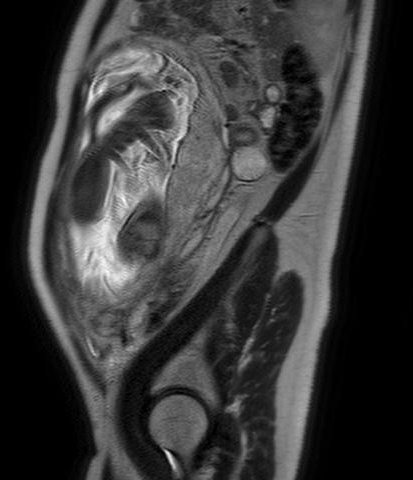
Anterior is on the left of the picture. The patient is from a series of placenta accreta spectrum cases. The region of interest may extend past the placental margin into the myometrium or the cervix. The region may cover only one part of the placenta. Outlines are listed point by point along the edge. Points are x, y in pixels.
MRI of the pelvis in pregnancy, sagittal plane, single-shot turbo spin echo.
- At its thickest the placenta accreta region of interest measures about 20% of its long extent.
Position of the placenta accreta region of interest: outline (151, 34) (191, 48) (211, 76) (229, 154) (223, 192) (198, 248) (168, 275) (159, 271) (169, 240) (167, 204) (201, 87) (193, 70) (152, 45).